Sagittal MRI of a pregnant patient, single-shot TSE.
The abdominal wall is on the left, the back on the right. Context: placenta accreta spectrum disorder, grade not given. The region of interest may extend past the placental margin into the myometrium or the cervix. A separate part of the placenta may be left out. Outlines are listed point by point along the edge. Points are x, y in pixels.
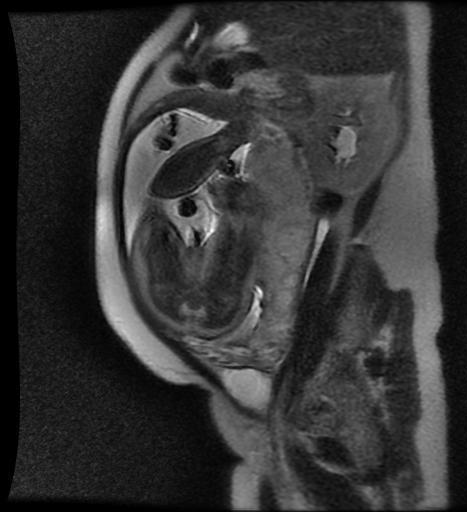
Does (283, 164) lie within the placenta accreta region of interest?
Yes, it is inside.
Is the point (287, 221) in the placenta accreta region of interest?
Yes, it is inside.
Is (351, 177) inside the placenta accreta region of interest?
No, it lies outside the region.
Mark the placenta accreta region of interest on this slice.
Placenta accreta region of interest: outline 264,116 289,132 306,158 312,221 289,337 270,371 220,366 190,348 245,338 264,311 263,210 244,174.